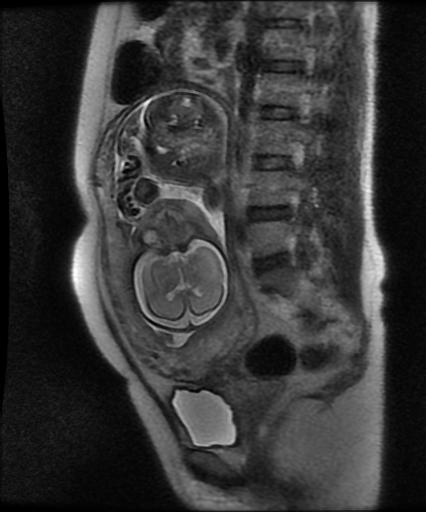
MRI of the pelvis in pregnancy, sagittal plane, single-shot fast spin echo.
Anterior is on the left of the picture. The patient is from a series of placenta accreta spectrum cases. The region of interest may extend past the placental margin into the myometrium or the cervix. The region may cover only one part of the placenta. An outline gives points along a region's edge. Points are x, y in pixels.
Region of interest for placenta accreta: outline 112,134 107,148 107,180 130,246 132,305 148,330 161,343 189,346 221,322 240,284 252,306 254,325 249,345 219,370 192,381 175,379 149,364 126,335 114,307 103,265 102,200 96,185 104,144.
The region fills about 4% of the picture. It spans about 50% of the picture's height.